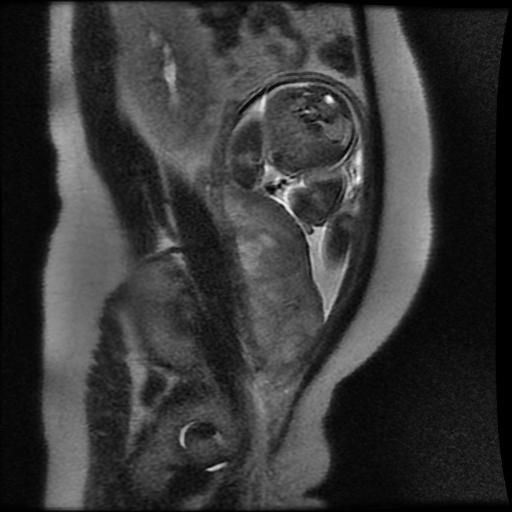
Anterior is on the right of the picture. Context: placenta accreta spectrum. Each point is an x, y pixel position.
Placental MRI, sagittal, single-shot turbo spin echo (ssh-TSE).
Position of the paraspinal muscle: (96, 47).
Position of the maternal bowel: (249, 77).
Position of the maternal kidney: (168, 118).
Position of the iliopsoas muscle: (130, 172).
Position of the placenta: (250, 250).
Position of the hip bone: (143, 307).
Position of the subcutaneous fat: (73, 362) and (308, 455).
Position of the gluteal muscle: (109, 403).